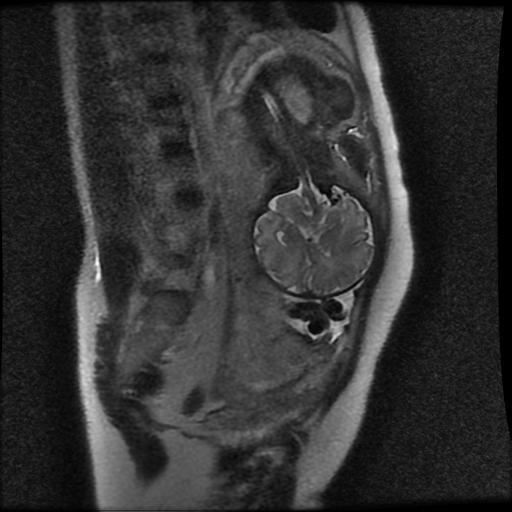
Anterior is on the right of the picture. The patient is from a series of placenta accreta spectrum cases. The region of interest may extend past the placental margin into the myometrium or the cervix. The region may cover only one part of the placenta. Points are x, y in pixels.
Placental MRI, sagittal, single-shot turbo spin echo.
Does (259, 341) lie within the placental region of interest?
Yes, it lies within the region.
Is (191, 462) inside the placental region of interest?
No, it lies outside the region.
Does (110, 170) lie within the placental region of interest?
No, it is outside.